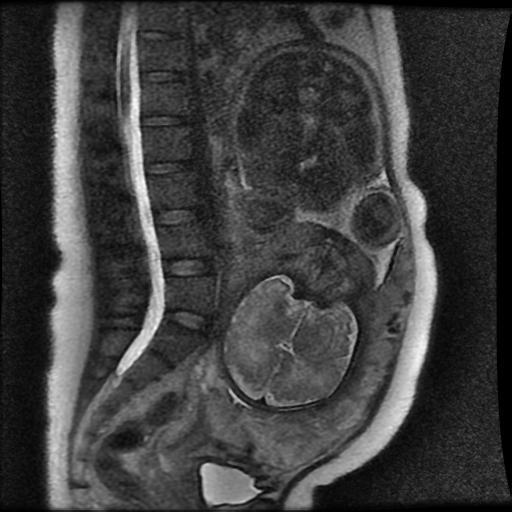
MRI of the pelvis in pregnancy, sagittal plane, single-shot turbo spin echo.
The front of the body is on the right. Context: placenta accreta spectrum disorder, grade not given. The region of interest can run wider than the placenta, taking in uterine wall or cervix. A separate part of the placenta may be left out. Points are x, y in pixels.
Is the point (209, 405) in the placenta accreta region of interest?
Yes, it is inside.
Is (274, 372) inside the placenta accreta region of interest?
No, it is outside.